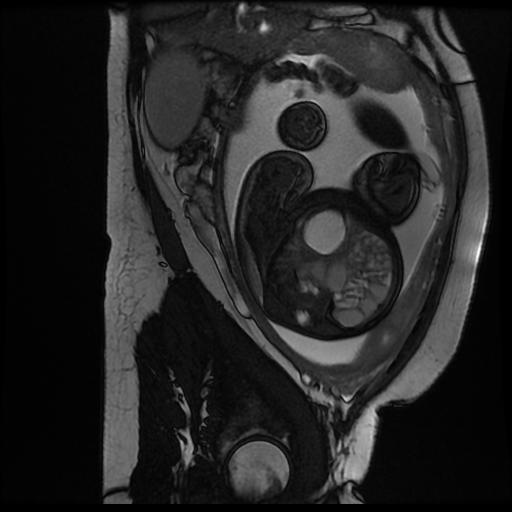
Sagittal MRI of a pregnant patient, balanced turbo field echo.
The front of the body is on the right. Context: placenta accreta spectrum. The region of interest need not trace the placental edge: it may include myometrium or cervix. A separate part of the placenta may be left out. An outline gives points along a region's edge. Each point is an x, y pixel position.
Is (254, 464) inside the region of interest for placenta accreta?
No.
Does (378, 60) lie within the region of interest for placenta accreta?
Yes.
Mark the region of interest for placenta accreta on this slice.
Region of interest for placenta accreta: outline 323,28 301,34 292,46 298,50 327,54 364,81 392,92 411,83 419,95 425,120 443,162 443,201 402,298 391,315 368,335 360,355 330,367 321,378 335,394 341,393 346,399 385,368 408,336 443,249 455,202 458,164 450,110 421,64 395,40 384,35 368,30.